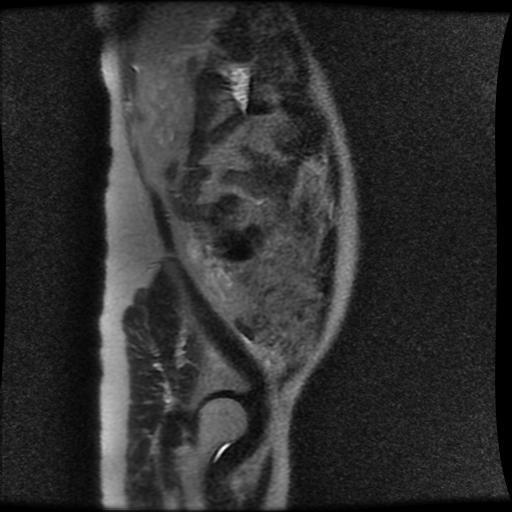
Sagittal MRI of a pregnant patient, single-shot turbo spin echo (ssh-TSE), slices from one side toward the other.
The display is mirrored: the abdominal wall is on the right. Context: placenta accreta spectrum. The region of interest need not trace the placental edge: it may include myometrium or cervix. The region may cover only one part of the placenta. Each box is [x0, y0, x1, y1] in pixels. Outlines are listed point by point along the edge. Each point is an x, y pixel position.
Image 1: region of interest for placenta accreta, box [232, 167, 328, 351].
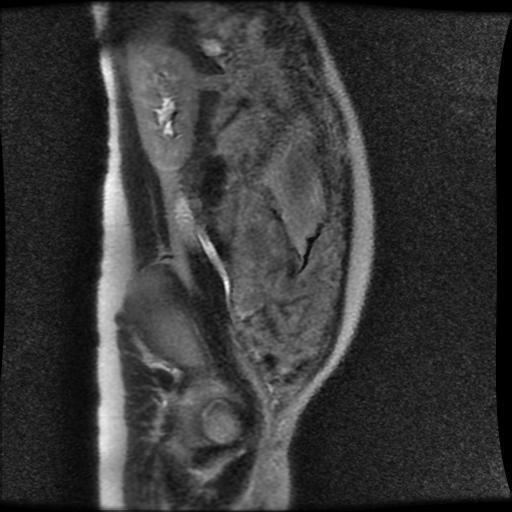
Image 2: region of interest, box [226, 152, 342, 379].
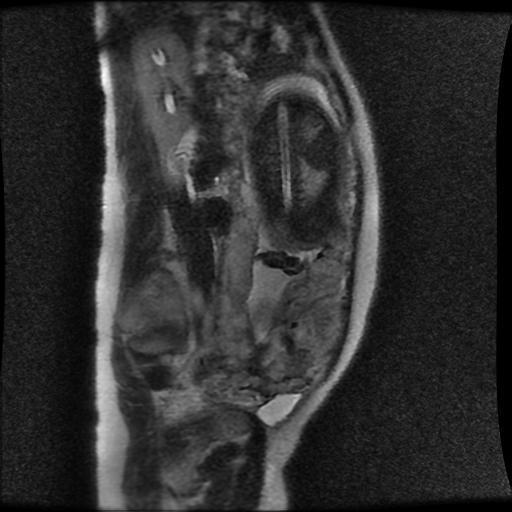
Image 3: region of interest, outline 235,206 215,283 210,369 202,393 212,405 248,407 310,385 328,367 343,323 350,243 343,215 313,271 280,296 273,329 256,343 247,310 254,236.
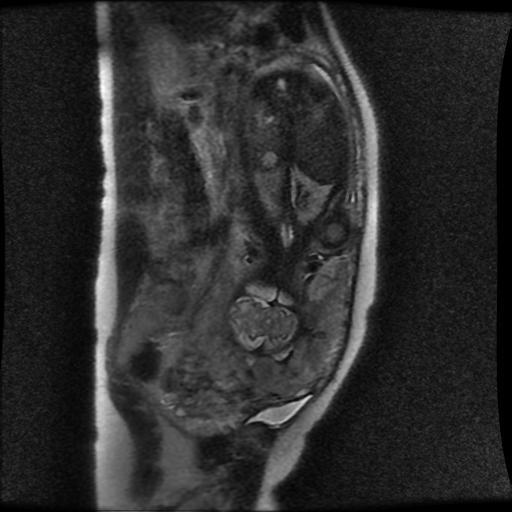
Image 4: region of interest, outline 226,239 167,372 169,407 195,422 248,419 264,403 314,392 336,368 346,331 351,256 315,272 296,343 282,359 243,361 223,316 230,282.
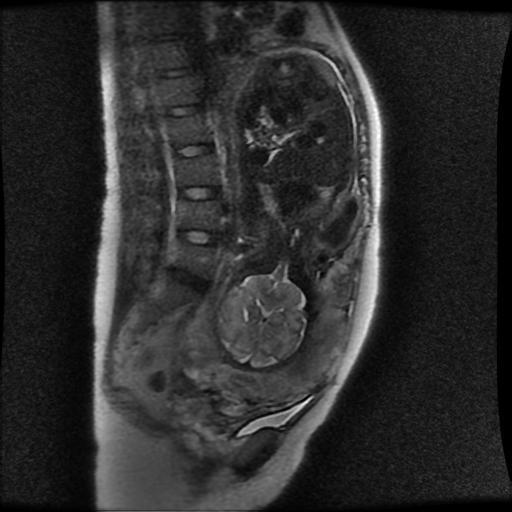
Image 5: region of interest, outline 365,222 350,250 326,278 318,322 293,366 268,373 230,368 217,358 211,343 212,288 196,304 183,327 180,375 174,388 182,415 205,427 232,429 243,418 291,400 319,377 347,333 363,257.
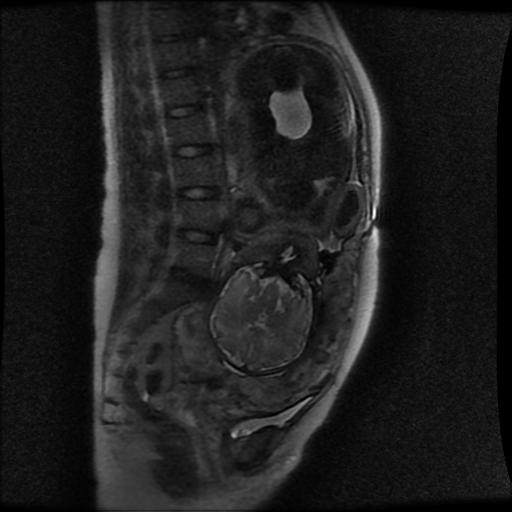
Image 6: region of interest, outline 363,236 345,244 335,265 304,360 286,374 264,380 228,375 213,354 206,333 212,297 190,307 174,323 176,376 159,404 199,427 220,428 252,416 275,415 320,388 349,320.
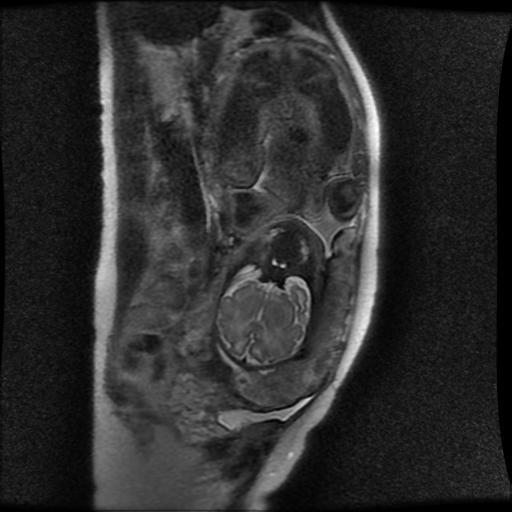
Image 7: region of interest, outline 353,227 343,228 330,243 310,358 271,375 236,375 218,353 214,311 228,249 195,296 179,336 174,400 187,413 236,408 261,411 298,400 320,386 334,363 355,289 357,232.
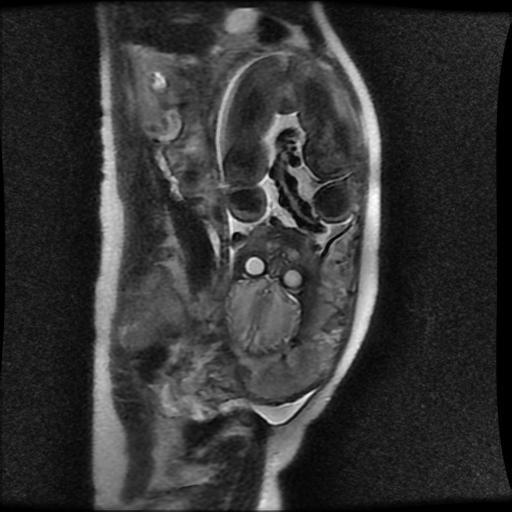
Image 8: region of interest, outline 359,217 332,242 305,327 288,348 257,367 244,366 231,349 222,325 222,276 228,252 216,285 194,303 190,332 176,345 164,368 166,386 186,400 223,401 239,395 275,403 292,401 319,384 334,365 354,290.
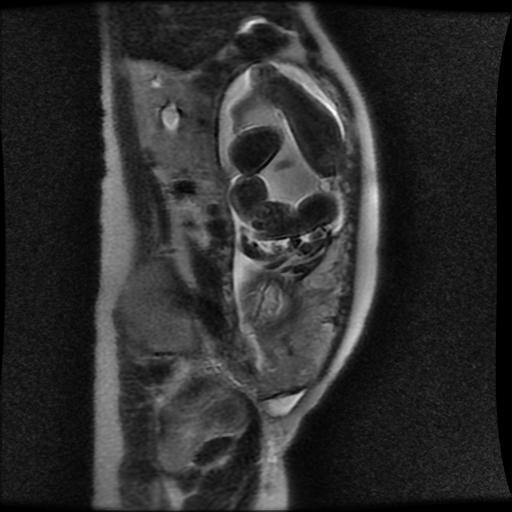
Image 9: region of interest, outline 350,224 305,278 296,308 274,336 263,340 264,364 259,372 229,332 227,356 232,368 262,396 308,386 319,371 349,285.
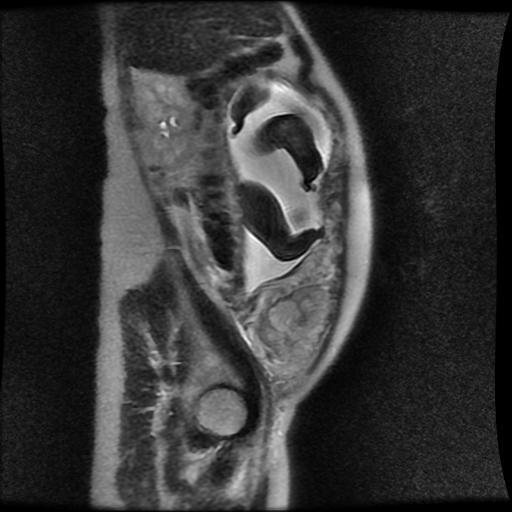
Image 10: region of interest, outline 335,198 317,241 291,275 254,288 244,304 234,307 260,356 274,370 289,370 314,359 328,329 335,308 339,254.